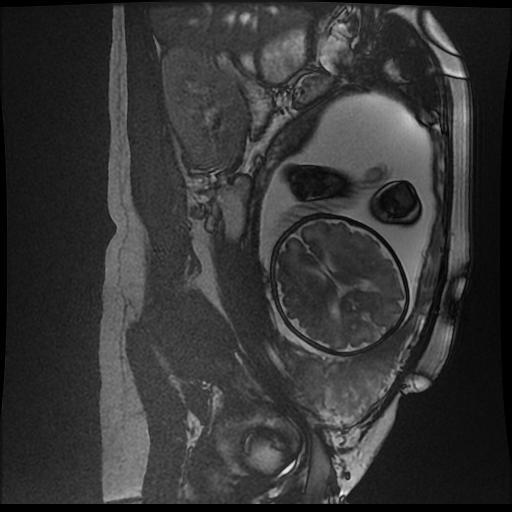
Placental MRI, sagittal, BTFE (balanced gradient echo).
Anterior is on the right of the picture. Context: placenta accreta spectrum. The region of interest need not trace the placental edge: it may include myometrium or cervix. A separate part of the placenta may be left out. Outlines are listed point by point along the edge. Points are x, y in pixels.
- The region of interest for placenta accreta fills about 3% of the picture.
Position of the region of interest for placenta accreta: outline 437,222 408,322 384,343 343,359 325,360 284,342 295,393 310,419 332,429 355,426 387,395 401,374 433,298 445,242 444,226.